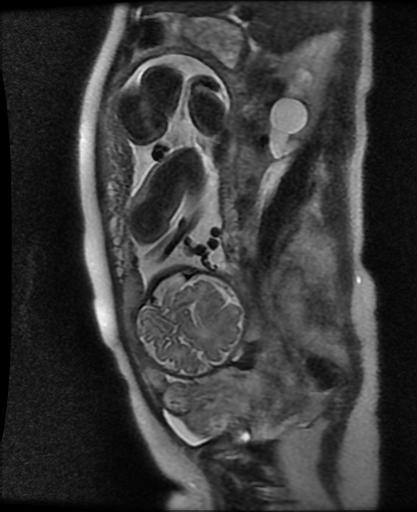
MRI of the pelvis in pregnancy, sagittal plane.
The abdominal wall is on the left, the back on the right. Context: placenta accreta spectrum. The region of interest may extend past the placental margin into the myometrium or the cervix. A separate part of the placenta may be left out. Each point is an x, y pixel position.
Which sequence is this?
Single-shot turbo spin echo.
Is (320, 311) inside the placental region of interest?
No, it is outside.
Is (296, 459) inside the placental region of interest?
No.
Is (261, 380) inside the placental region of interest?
Yes, it lies within the region.